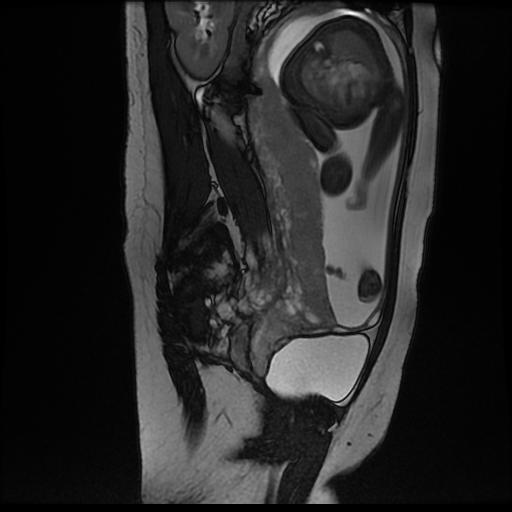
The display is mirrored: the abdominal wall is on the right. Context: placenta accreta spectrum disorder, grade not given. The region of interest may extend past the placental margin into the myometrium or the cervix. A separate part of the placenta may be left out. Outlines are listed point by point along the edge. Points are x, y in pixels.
Sagittal MRI of the gravid uterus, two sequences at about the same level.
Image 1, balanced steady-state free precession: region of interest for placenta accreta, outline 270,73 261,95 249,99 249,139 287,272 279,295 261,311 302,333 326,332 333,321 325,291 316,159 295,128.
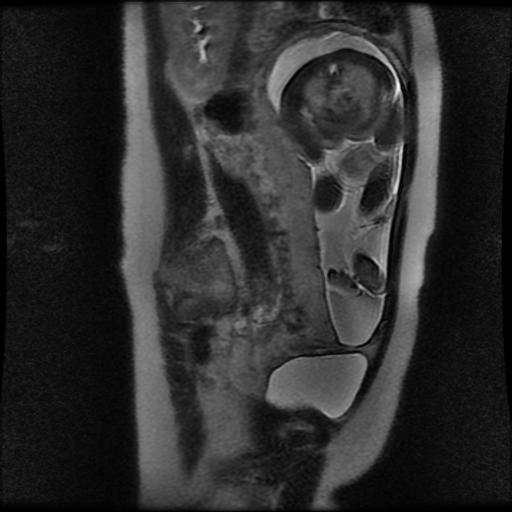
Image 2, single-shot turbo spin echo: region of interest, outline 257,78 250,161 283,277 284,329 312,346 334,347 315,256 312,187 305,166 276,135.